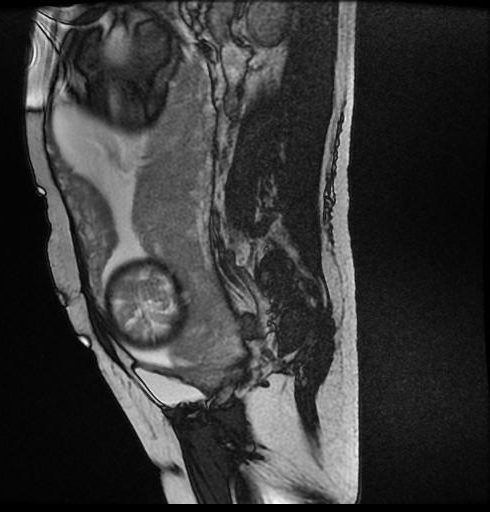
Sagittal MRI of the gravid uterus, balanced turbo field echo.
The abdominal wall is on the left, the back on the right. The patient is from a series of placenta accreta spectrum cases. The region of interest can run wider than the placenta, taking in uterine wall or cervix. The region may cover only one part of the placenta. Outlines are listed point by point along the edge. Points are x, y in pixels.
- The region of interest for placenta accreta fills about 7% of the picture.
- It is at most about 25% as thick as it is long.
Region of interest for placenta accreta: outline (196, 56) (207, 62) (215, 107) (207, 237) (248, 356) (243, 374) (221, 389) (179, 375) (170, 350) (187, 326) (187, 290) (171, 266) (144, 247) (132, 218) (153, 130) (173, 83).